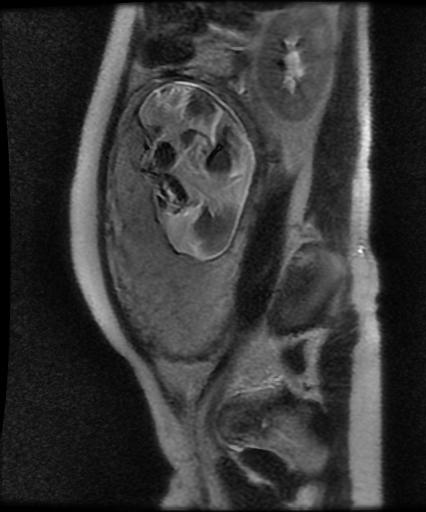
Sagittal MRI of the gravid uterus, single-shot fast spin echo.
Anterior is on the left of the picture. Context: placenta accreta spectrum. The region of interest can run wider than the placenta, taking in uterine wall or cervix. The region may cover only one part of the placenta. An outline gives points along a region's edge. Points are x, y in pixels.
Region of interest for placenta accreta: outline 134,104 146,145 141,174 171,250 195,266 214,260 237,243 253,203 233,303 217,344 196,359 165,358 145,342 121,305 111,267 107,176 114,141.
The region takes up about 8% of the picture's area. From top to bottom the region covers roughly 50% of the picture.